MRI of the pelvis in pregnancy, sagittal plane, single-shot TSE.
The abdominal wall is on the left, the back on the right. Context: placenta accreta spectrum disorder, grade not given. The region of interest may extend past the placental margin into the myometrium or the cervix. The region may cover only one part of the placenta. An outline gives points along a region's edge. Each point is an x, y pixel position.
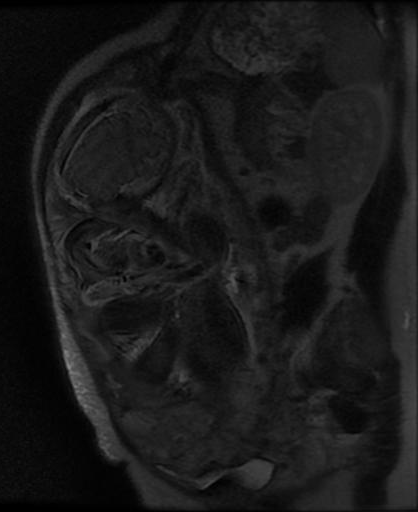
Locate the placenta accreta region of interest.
Placenta accreta region of interest: outline (213, 172) (239, 195) (263, 235) (276, 355) (266, 431) (254, 457) (194, 475) (162, 466) (128, 439) (79, 331) (111, 358) (153, 379) (192, 388) (248, 380) (253, 310).